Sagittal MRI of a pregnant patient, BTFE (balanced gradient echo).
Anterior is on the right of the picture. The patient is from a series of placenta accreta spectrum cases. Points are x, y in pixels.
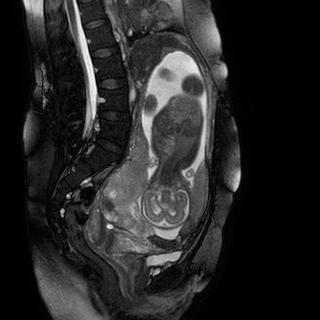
Maternal vertebral body: (88, 16) and (112, 132).
Amniotic fluid: (180, 65).
Fetal trunk: (191, 121).
Subcutaneous fat: (221, 147).
Fetal brain: (172, 217).
Rectum or sigmoid colon: (114, 301).
Pubic bone: (168, 302).